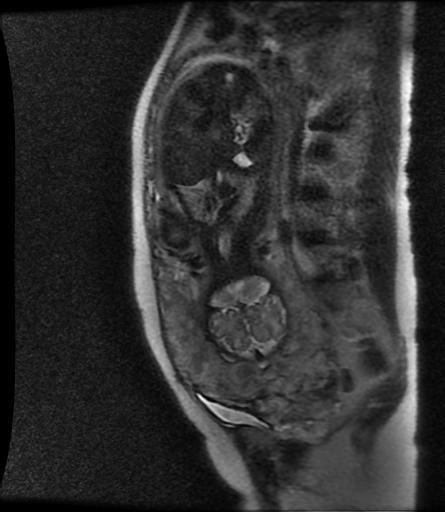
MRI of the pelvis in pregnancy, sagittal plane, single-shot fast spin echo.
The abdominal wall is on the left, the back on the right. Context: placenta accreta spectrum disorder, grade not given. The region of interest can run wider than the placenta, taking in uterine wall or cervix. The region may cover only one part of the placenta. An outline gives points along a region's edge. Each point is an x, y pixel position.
From top to bottom the placental region of interest covers roughly 35% of the picture. It takes up about 7% of the picture's area.
{"placental region of interest": "outline 273,240 296,258 310,299 332,325 338,352 326,403 301,420 274,420 194,390 172,358 160,309 154,244 197,294 208,338 236,362 270,367 293,320 284,288 259,259 259,250"}